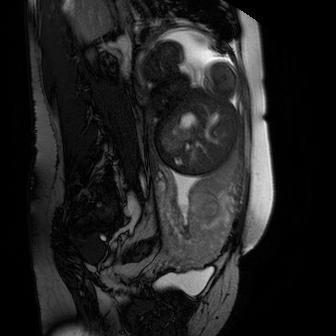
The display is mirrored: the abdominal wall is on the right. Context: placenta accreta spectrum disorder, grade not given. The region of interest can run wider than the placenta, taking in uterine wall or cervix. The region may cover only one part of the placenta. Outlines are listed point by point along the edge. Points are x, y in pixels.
Sagittal MRI of a pregnant patient, balanced steady-state free precession.
The placenta accreta region of interest fills about 6% of the picture.
{"placenta accreta region of interest": "outline 244,118 239,140 228,162 219,172 199,181 192,189 189,227 181,220 181,205 178,206 176,202 172,175 159,167 152,169 164,257 181,273 191,268 199,270 204,267 216,259 226,245 238,212 244,177"}